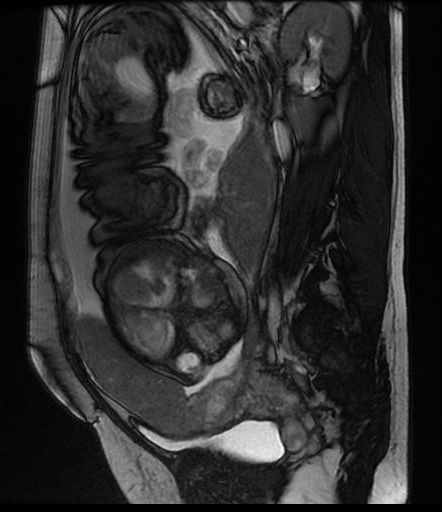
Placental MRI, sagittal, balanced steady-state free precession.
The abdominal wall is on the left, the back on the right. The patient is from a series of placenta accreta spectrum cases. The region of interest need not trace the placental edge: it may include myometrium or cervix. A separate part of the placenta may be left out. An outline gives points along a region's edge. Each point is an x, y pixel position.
- The placental region of interest fills about 8% of the picture.
- It spans about 60% of the picture's height.
Position of the placental region of interest: outline 250,118 277,151 271,238 259,269 262,349 256,375 231,417 206,434 172,437 96,384 77,349 74,323 84,314 108,325 138,362 181,385 188,397 231,376 250,327 249,289 220,227 218,192 229,145.